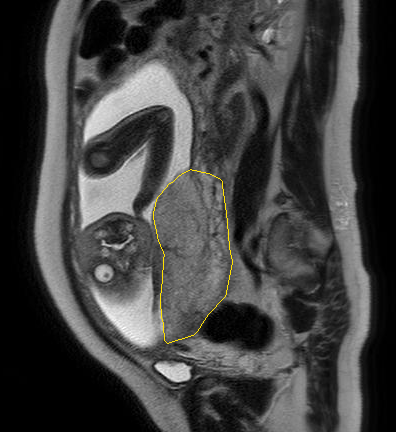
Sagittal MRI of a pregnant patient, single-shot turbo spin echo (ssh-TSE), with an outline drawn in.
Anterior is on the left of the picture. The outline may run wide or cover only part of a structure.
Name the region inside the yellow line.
The region of interest for placenta accreta. At its thickest the region measures about 40% of its long extent. It spans about 40% of the picture's height.